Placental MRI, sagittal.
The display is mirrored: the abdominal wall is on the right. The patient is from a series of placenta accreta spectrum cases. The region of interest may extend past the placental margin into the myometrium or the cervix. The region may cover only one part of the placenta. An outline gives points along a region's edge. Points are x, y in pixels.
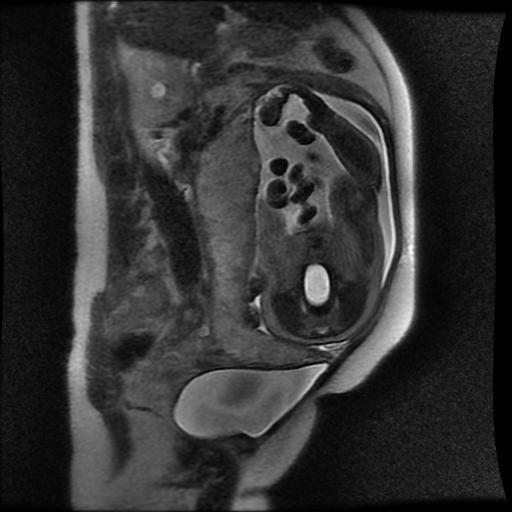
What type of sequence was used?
Single-shot TSE.
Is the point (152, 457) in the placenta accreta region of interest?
No.
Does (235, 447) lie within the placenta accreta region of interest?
No.
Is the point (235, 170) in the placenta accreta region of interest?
Yes, it is inside.
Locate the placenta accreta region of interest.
Placenta accreta region of interest: outline 250,94 223,119 205,145 194,202 208,269 208,298 204,310 161,358 156,391 176,394 199,374 215,370 270,371 330,354 266,336 247,310 246,279 255,250 255,191 260,173 253,147.